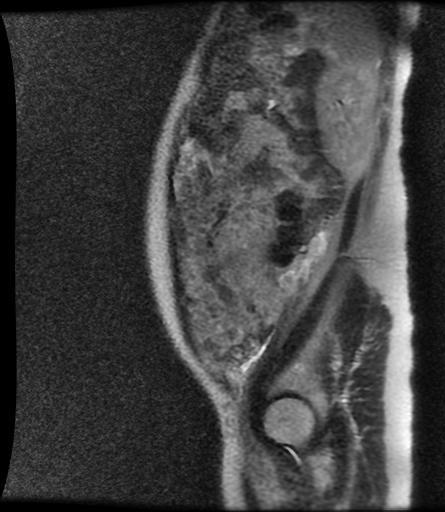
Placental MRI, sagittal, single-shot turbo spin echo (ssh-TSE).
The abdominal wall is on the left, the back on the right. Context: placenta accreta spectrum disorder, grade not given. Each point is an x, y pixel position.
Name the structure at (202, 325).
Placenta.
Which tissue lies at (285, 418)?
Femoral head.
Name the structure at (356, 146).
Maternal liver.
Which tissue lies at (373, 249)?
Subcutaneous fat.